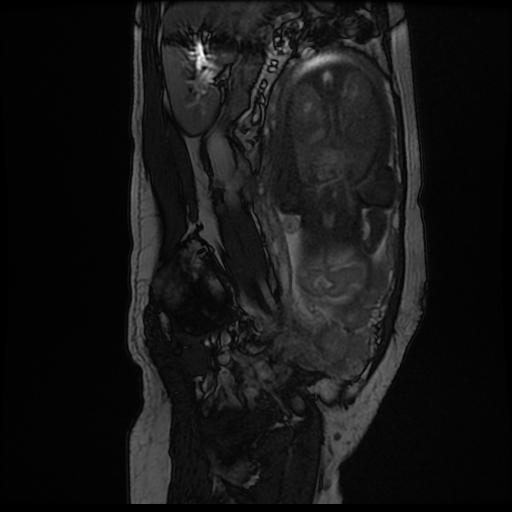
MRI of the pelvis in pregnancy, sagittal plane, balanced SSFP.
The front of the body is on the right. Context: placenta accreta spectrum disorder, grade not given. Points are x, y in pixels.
Position of the paraspinal muscle: (166, 163).
Position of the fetal trunk: (346, 230).
Position of the hip bone: (170, 258).
Position of the iliopsoas muscle: (248, 266).
Position of the placenta: (360, 320) and (286, 327).
Position of the gluteal muscle: (175, 357).